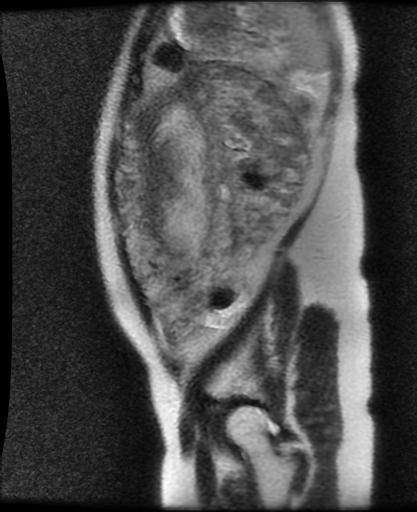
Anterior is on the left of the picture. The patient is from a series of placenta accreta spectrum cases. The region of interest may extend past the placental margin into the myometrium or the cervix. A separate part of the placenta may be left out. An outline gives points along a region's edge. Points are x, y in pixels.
Sagittal MRI of a pregnant patient, single-shot fast spin echo.
Region of interest for placenta accreta: outline 223,162 229,192 225,254 205,285 200,323 179,336 165,337 139,285 127,245 120,190 125,167 131,163 166,251 171,256 188,257 207,232 213,171.
- The region fills about 4% of the picture.